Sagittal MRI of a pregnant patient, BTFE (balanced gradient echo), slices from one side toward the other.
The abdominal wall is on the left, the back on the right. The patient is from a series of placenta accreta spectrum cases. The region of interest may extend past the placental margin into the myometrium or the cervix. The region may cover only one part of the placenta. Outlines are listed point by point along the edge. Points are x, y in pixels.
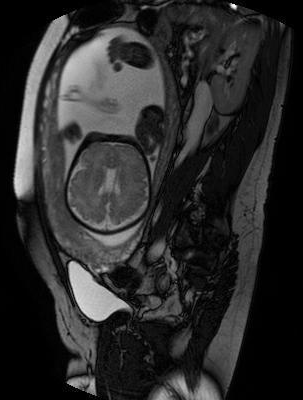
Image 1: placenta accreta region of interest, outline 58,58 63,61 56,84 56,116 66,212 79,229 110,247 120,246 140,228 136,245 126,259 104,273 89,269 59,248 47,219 38,155 39,121 43,86 51,65.
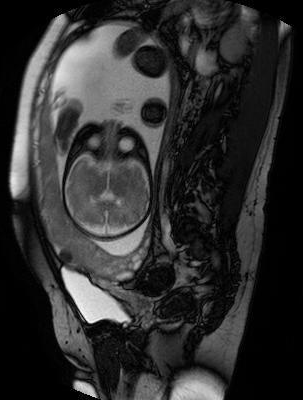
Image 2: region of interest, outline 40,93 46,93 57,198 68,222 92,245 112,257 126,257 134,252 150,228 150,240 142,262 133,277 125,282 105,278 74,266 56,251 42,218 35,184 32,128 34,108.
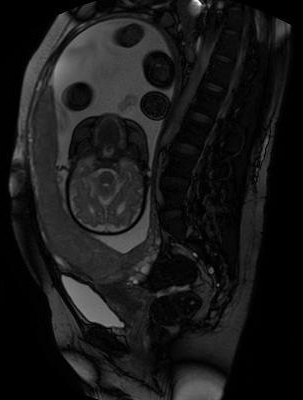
Image 3: region of interest, outline 42,87 51,89 53,95 57,144 54,183 68,219 90,237 125,253 147,240 155,205 160,248 143,279 134,285 146,289 150,300 142,315 132,322 117,314 93,285 60,267 41,237 31,178 28,124 31,105.
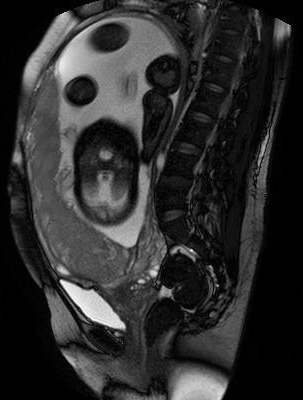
Image 4: region of interest, outline 50,67 58,139 53,182 61,201 85,225 124,248 134,248 150,228 163,237 165,257 152,287 155,295 141,311 126,313 110,303 103,289 61,277 42,245 29,192 24,131 34,85.
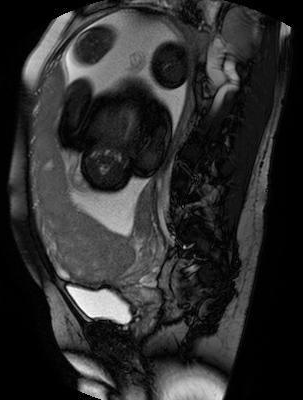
Image 5: region of interest, outline 54,54 62,93 50,131 72,207 112,235 127,239 139,200 154,179 156,220 164,244 151,283 82,286 57,275 50,260 32,200 29,148 33,102.
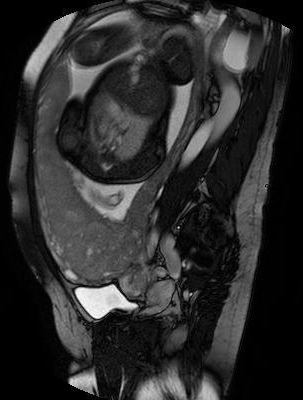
Image 6: region of interest, outline 64,53 69,92 53,125 54,146 61,166 92,209 113,223 126,221 142,185 171,155 152,199 138,259 120,279 91,286 66,279 55,264 40,230 34,196 31,149 36,104 42,81.
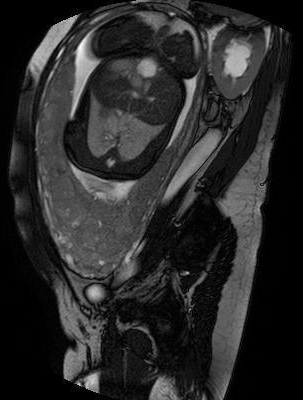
Image 7: region of interest, outline 66,49 73,49 73,70 62,134 65,163 94,201 110,205 123,200 177,144 167,183 151,215 116,270 104,278 82,275 60,257 43,222 35,183 38,104 56,56.
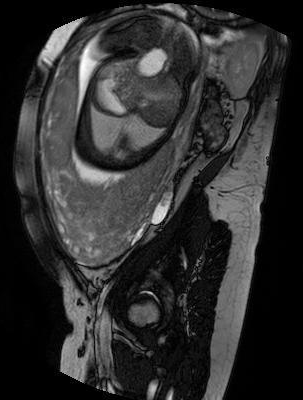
Image 8: region of interest, outline 73,53 79,59 67,142 78,178 91,185 122,181 152,162 175,137 175,166 145,231 123,255 93,266 71,256 38,166 44,100 59,61.
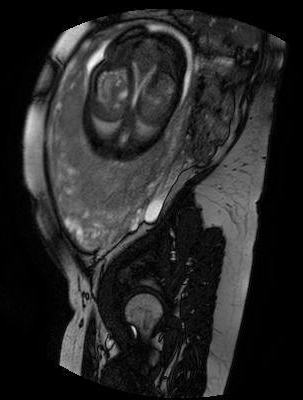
Image 9: region of interest, outline 74,57 81,63 80,140 108,166 127,166 148,154 182,109 190,110 180,149 137,227 104,254 82,250 66,232 47,165 49,112 57,84.